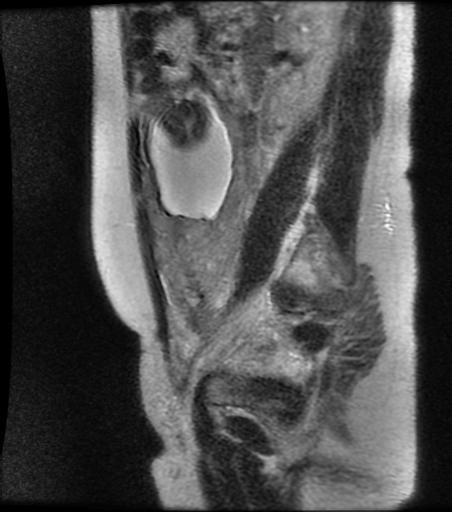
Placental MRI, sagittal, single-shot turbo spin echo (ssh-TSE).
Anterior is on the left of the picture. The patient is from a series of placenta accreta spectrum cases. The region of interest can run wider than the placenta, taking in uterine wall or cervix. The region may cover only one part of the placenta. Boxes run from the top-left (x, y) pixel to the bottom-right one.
Placental region of interest: box (148, 212) to (238, 325).
- From top to bottom the region covers roughly 20% of the picture.